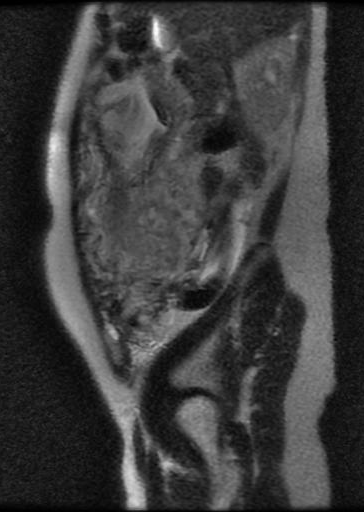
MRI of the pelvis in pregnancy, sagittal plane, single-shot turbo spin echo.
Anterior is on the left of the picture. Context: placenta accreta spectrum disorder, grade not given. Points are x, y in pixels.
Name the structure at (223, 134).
Maternal bowel.
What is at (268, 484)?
Hip or thigh muscle.
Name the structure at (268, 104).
Maternal liver.
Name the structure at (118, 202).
Placenta.
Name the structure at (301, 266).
Subcutaneous fat.